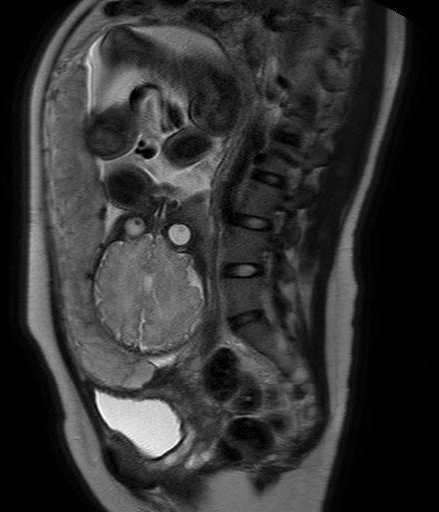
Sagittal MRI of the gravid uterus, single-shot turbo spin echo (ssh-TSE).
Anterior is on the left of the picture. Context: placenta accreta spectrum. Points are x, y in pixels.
Position of the maternal vertebral body: (256, 201).
Position of the fetal brain: (171, 284) and (133, 325).
Position of the placenta: (103, 367).
Position of the rectum or sigmoid colon: (224, 381) and (256, 436).